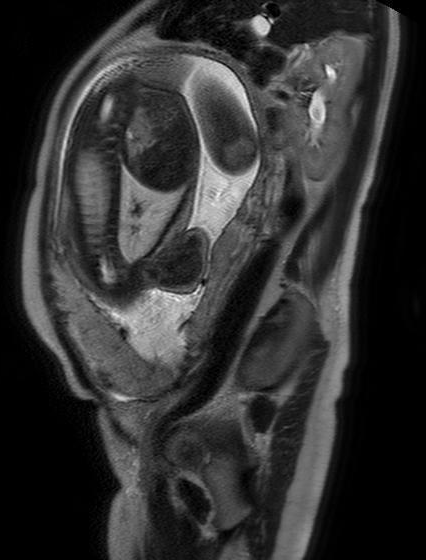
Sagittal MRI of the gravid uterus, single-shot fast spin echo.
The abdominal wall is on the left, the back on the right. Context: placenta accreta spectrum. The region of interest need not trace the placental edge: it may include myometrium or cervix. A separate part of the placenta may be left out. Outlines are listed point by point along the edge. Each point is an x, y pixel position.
The placental region of interest spans about 35% of the picture's height.
Position of the placental region of interest: outline (255, 208) (260, 223) (206, 346) (196, 367) (173, 388) (149, 399) (122, 392) (82, 356) (51, 297) (52, 250) (64, 275) (134, 355) (173, 375) (183, 363) (190, 317) (207, 290) (213, 251) (241, 213).